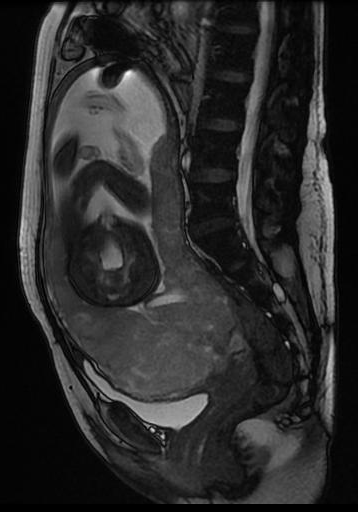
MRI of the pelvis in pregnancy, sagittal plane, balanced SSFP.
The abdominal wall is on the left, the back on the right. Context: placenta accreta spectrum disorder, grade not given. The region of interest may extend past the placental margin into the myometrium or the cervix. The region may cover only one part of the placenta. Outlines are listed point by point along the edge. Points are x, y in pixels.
{"placenta accreta region of interest": "outline 170,134 179,134 182,231 230,295 257,363 254,383 238,398 195,394 151,403 114,388 60,322 45,282 50,209 57,217 63,273 87,304 143,313 147,301 163,293 152,164 156,142"}
The region spans about 55% of the picture's height. It fills about 13% of the picture.